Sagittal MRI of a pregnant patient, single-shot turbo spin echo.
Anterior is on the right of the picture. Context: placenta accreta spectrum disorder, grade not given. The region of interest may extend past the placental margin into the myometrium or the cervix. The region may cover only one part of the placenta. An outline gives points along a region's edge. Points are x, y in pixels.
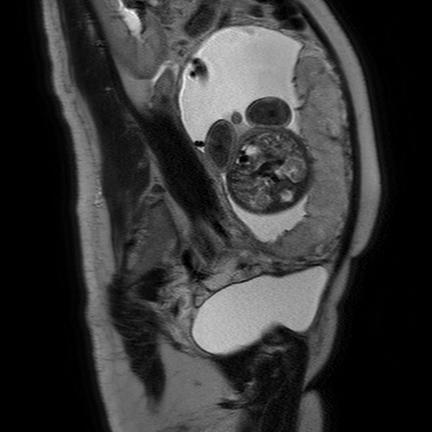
Position of the placental region of interest: outline (310, 42) (298, 60) (297, 84) (315, 165) (308, 214) (275, 243) (232, 235) (211, 275) (211, 289) (264, 272) (295, 272) (330, 258) (344, 233) (350, 147) (342, 89) (324, 50).
The region takes up about 7% of the picture's area.